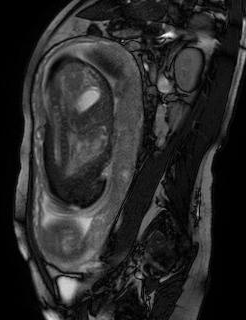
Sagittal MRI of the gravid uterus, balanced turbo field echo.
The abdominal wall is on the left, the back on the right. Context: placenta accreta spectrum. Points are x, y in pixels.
Maternal bowel: (150, 18).
Paraspinal muscle: (211, 88).
Fetal trunk: (91, 95), (90, 131) and (90, 184).
Placenta: (123, 117).
Iliopsoas muscle: (139, 200).
Amniotic fluid: (49, 214).